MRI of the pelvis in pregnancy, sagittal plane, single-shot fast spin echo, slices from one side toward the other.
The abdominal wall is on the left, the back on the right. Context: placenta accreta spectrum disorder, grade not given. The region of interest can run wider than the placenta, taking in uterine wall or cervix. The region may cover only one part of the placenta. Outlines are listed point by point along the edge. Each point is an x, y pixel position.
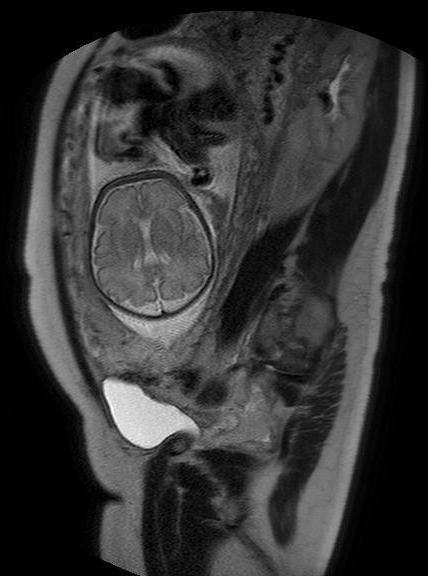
Image 1: region of interest for placenta accreta, outline 80,88 86,203 82,247 93,290 105,310 128,331 164,350 208,316 196,349 175,370 150,380 104,369 75,324 60,252 55,182 69,104.
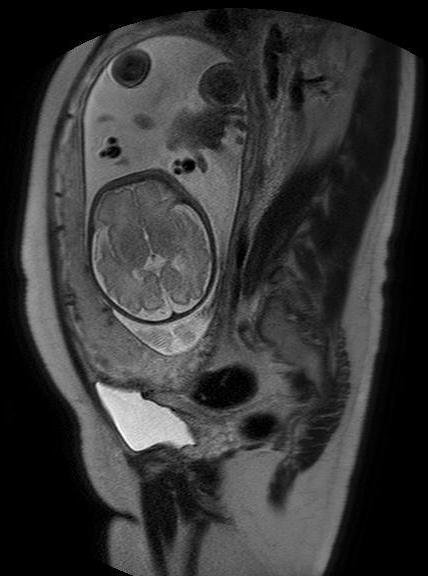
Image 2: region of interest, outline 79,115 83,274 111,314 161,356 198,347 211,327 211,344 193,379 176,392 100,378 75,339 57,285 51,195 55,138 66,120.
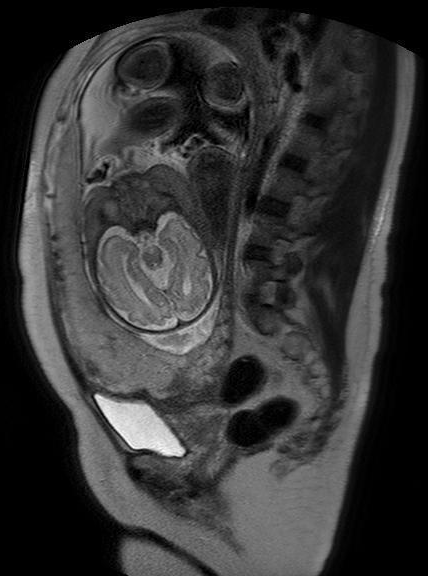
Image 3: region of interest, outline 68,107 76,109 81,131 82,268 102,315 145,345 176,356 207,345 226,325 225,351 212,387 181,410 155,405 144,393 123,397 99,391 79,375 61,331 45,233 42,166 47,132.
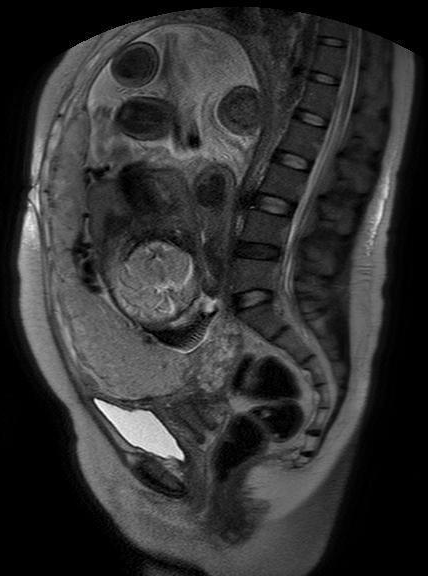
Image 4: region of interest, outline 74,99 88,132 74,264 125,323 177,354 198,353 225,310 238,335 219,385 197,389 224,406 216,436 200,449 154,404 115,403 90,391 52,313 41,183 54,122.
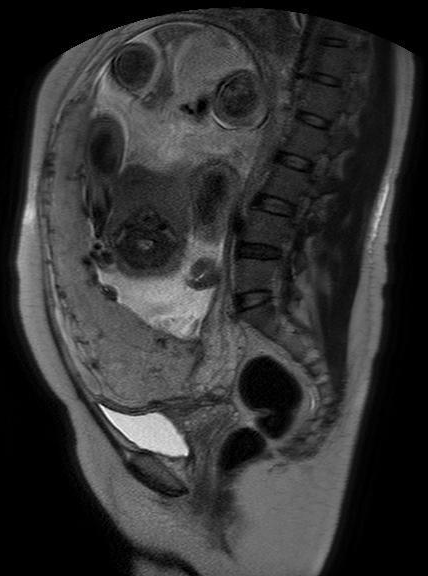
Image 5: region of interest, outline 72,93 88,102 78,185 90,276 135,320 164,337 193,341 206,333 212,301 226,284 247,343 225,396 134,411 107,406 82,382 51,299 38,209 54,116.
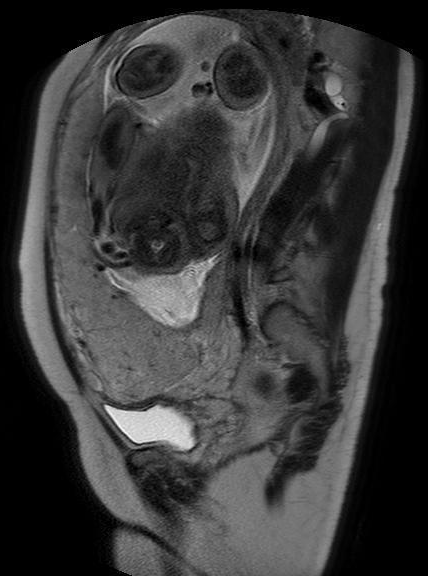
Image 6: region of interest, outline 95,71 103,96 87,142 87,214 101,271 116,291 158,325 180,330 195,320 230,247 238,336 233,370 197,400 116,403 96,394 70,360 56,315 48,264 52,141 69,96.
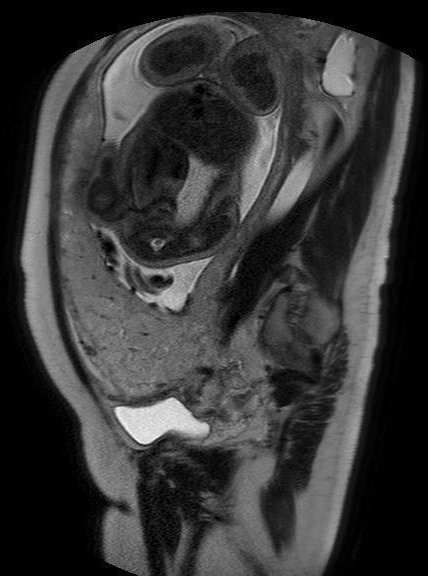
Image 7: region of interest, outline 90,70 96,74 104,127 86,180 85,214 116,275 139,301 168,313 179,312 214,258 250,222 220,291 220,331 211,362 185,388 137,402 107,398 83,371 58,299 55,219 60,166 75,100.
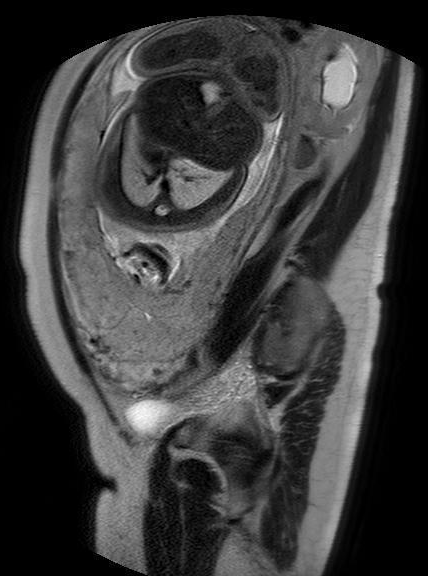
Image 8: region of interest, outline 108,63 92,201 103,250 130,283 150,293 176,284 238,213 261,204 266,214 171,382 125,391 88,358 60,295 54,209 72,110.
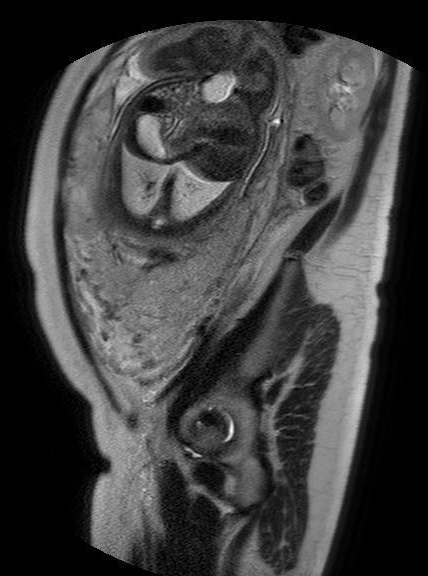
Image 9: region of interest, outline 118,56 103,140 101,218 114,256 125,264 159,263 206,242 233,210 277,120 283,154 266,214 203,335 176,370 147,380 113,367 83,326 63,243 64,163 76,110.
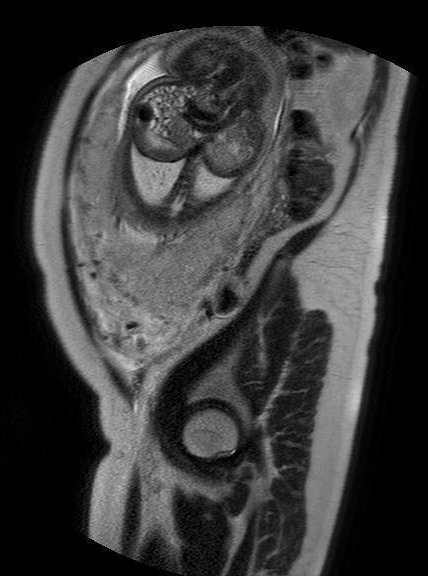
Image 10: region of interest, outline 120,79 107,184 122,234 158,245 192,237 276,160 247,236 213,295 173,349 144,363 96,333 72,258 66,195 88,103.
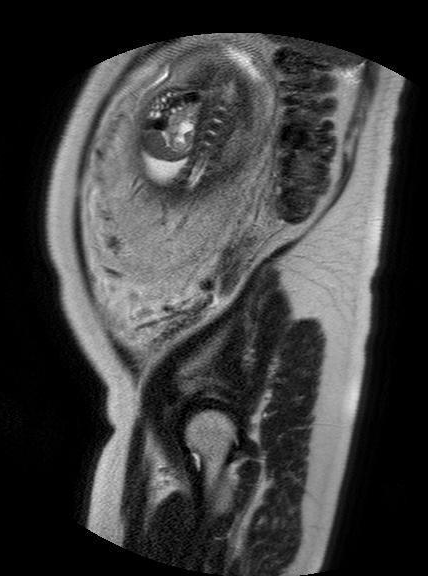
Image 11: region of interest, outline 157,59 130,124 136,183 146,201 196,207 267,150 208,294 184,329 149,336 118,330 93,288 82,204 89,143 107,97 138,66.